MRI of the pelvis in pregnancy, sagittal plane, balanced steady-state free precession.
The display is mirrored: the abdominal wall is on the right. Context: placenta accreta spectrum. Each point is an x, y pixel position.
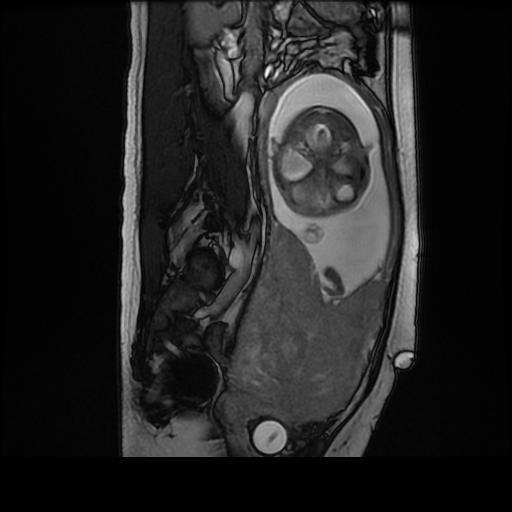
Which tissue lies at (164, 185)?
Paraspinal muscle.
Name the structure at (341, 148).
Fetal brain.
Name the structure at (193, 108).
Iliopsoas muscle.
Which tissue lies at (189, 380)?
Rectum or sigmoid colon.
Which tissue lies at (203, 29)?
Maternal kidney.